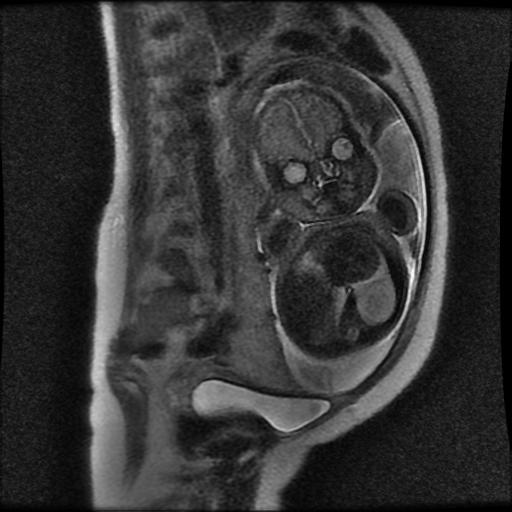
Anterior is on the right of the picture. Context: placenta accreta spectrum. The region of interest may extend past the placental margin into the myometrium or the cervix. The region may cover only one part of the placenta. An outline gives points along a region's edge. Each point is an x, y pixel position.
MRI of the pelvis in pregnancy, sagittal plane, single-shot turbo spin echo.
Measurements: The placental region of interest takes up about 3% of the picture's area. It spans about 40% of the picture's height.
Placental region of interest: outline (258, 182) (245, 185) (238, 225) (237, 218) (237, 284) (221, 366) (251, 386) (296, 393) (279, 363) (265, 274) (253, 244).